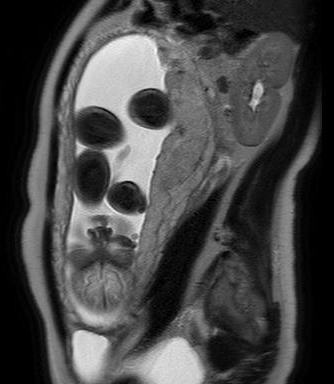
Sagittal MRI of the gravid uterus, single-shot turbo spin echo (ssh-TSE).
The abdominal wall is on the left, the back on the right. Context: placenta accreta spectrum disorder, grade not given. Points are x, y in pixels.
Maternal bowel: (212, 47).
Amniotic fluid: (132, 55).
Placenta: (193, 112).
Fetal limb: (97, 129) and (91, 174).
Paraspinal muscle: (249, 216).
Iliopsoas muscle: (190, 241) and (164, 302).